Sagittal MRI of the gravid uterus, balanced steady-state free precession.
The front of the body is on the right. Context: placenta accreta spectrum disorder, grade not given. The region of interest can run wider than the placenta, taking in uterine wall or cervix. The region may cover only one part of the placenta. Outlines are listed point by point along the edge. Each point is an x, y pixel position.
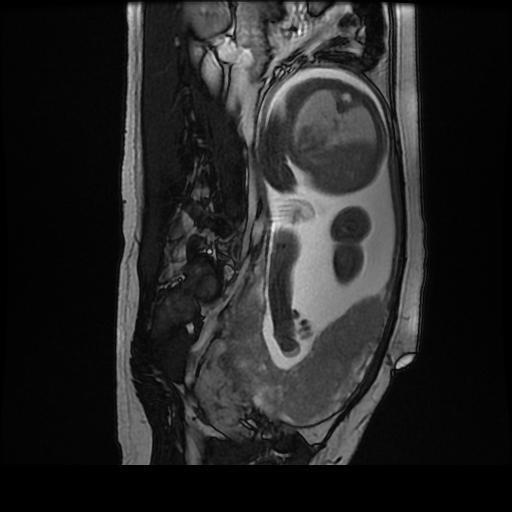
Position of the placenta accreta region of interest: outline (263, 232) (198, 360) (192, 389) (215, 427) (230, 437) (247, 430) (239, 416) (245, 406) (297, 428) (336, 415) (368, 370) (385, 323) (381, 290) (331, 322) (290, 368) (277, 371) (260, 334).
- From top to bottom the region covers roughly 40% of the picture.
- It takes up about 7% of the picture's area.